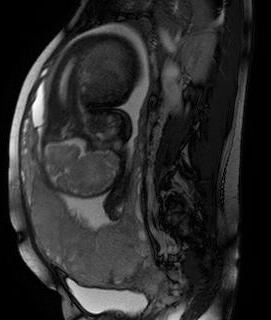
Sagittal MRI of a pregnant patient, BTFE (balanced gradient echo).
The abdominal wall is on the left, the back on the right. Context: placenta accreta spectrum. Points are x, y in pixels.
Position of the amniotic fluid: (90, 209).
Position of the placenta: (64, 230) and (115, 239).
Position of the maternal bladder: (104, 301).